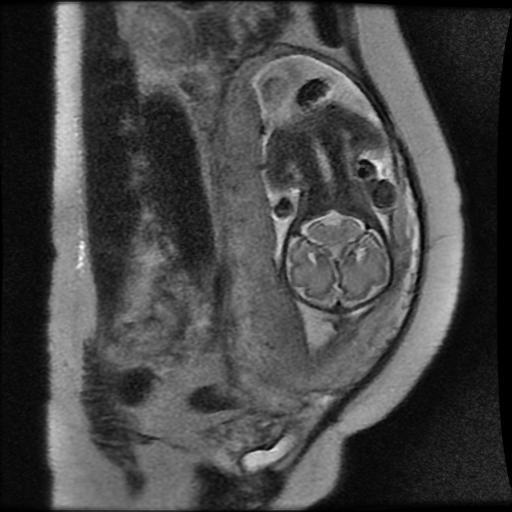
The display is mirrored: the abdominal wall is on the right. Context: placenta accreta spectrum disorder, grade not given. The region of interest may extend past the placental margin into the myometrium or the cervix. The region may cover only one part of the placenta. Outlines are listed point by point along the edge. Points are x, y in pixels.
MRI of the pelvis in pregnancy, sagittal plane, single-shot turbo spin echo.
- The region of interest for placenta accreta fills about 10% of the picture.
- It spans about 65% of the picture's height.
Position of the region of interest for placenta accreta: outline 248,81 229,85 213,140 227,264 225,346 232,385 243,397 265,411 292,411 308,396 348,385 398,329 415,286 418,208 396,158 392,289 376,308 334,332 315,357 272,259 260,114.